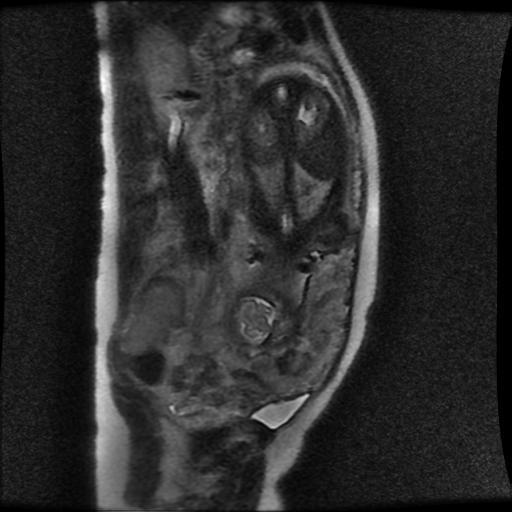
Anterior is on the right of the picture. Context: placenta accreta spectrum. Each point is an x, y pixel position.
Placental MRI, sagittal, single-shot turbo spin echo (ssh-TSE).
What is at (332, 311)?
Placenta.
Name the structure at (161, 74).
Maternal kidney.
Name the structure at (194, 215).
Iliopsoas muscle.
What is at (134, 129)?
Paraspinal muscle.